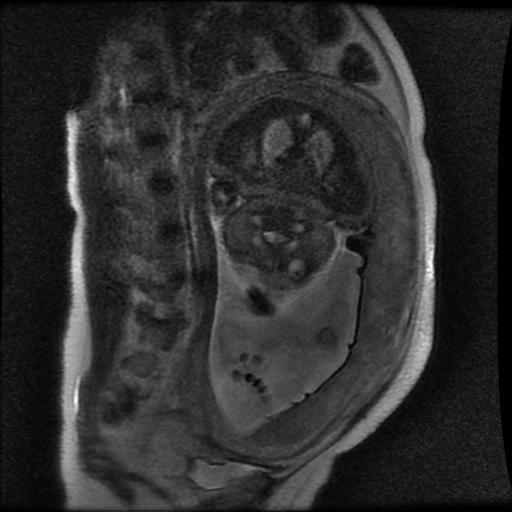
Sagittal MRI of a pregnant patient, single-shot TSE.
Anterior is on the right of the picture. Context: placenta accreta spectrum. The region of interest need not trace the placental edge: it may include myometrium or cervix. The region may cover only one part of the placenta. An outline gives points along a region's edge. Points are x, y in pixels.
Measurements: From top to bottom the placental region of interest covers roughly 70% of the picture.
Position of the placental region of interest: outline (361, 104) (380, 196) (354, 347) (332, 379) (234, 450) (259, 456) (299, 450) (364, 396) (399, 350) (418, 268) (416, 210) (405, 166).